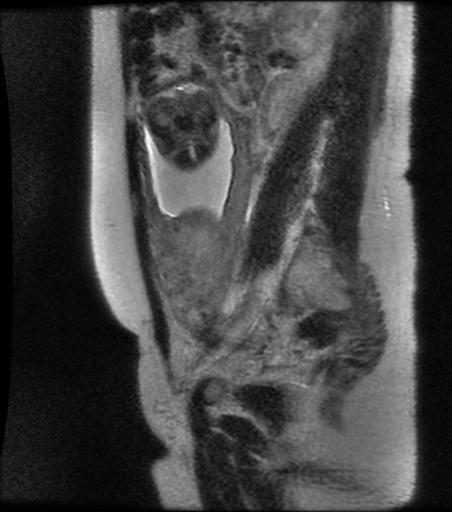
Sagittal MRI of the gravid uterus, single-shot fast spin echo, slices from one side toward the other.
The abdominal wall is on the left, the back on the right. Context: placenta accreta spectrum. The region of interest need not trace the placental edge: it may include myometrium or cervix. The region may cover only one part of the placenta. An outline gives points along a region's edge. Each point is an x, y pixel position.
Image 1: placental region of interest, outline 202,208 221,223 233,217 244,227 220,320 195,336 154,271 147,223.
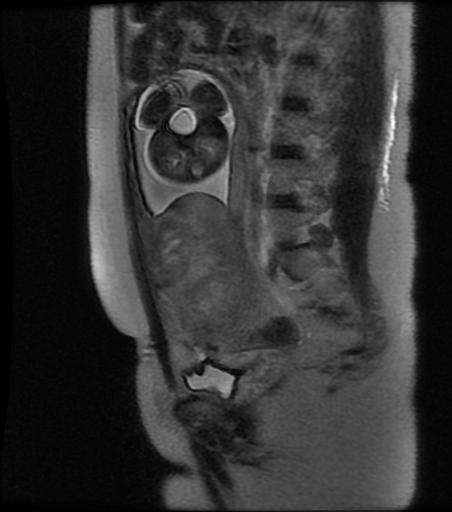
Image 2: region of interest, outline 241,176 267,288 264,307 240,341 215,358 195,358 177,340 153,286 144,205 155,216 173,199 207,195 230,209.
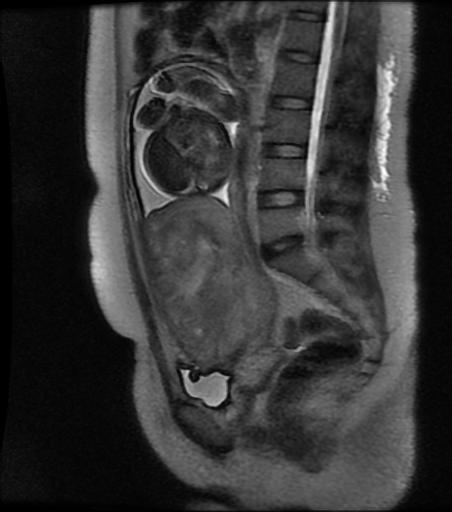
Image 3: region of interest, outline 235,185 243,188 246,227 272,285 276,313 256,354 239,366 207,370 169,327 154,297 139,226 182,198 212,197 230,209.
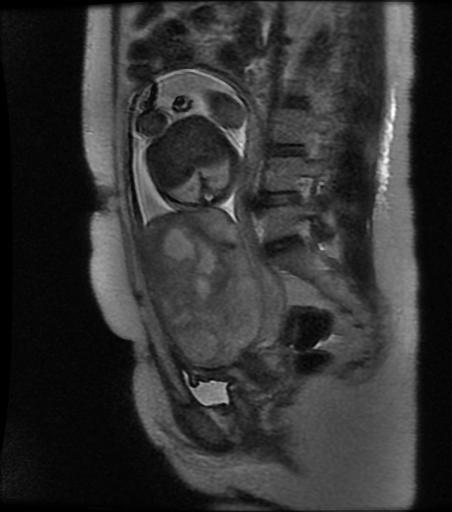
Image 4: region of interest, outline 204,208 223,211 237,225 249,213 284,290 273,343 291,362 287,380 270,393 248,392 229,375 195,369 155,313 137,229.
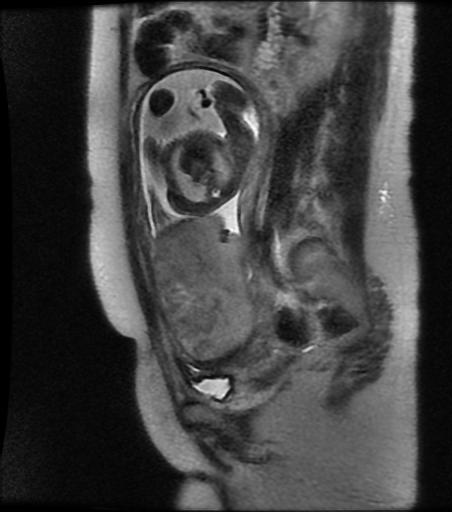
Image 5: region of interest, outline 212,215 226,234 242,241 259,301 259,329 228,361 204,364 173,337 151,262 161,233 188,217.
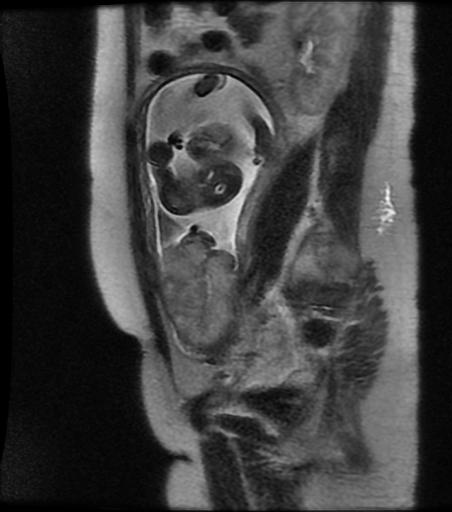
Image 6: region of interest, outline 189,238 201,239 211,253 230,257 240,280 236,331 218,353 188,347 172,327 160,295 157,255.